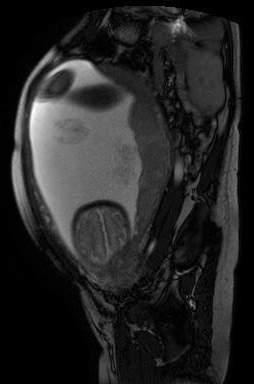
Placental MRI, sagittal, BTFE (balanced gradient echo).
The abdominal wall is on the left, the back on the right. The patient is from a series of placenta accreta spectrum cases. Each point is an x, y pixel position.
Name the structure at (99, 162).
Amniotic fluid.
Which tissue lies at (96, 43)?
Maternal bowel.
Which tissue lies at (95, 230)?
Fetal brain.
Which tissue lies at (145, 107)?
Placenta.
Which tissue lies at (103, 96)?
Fetal limb.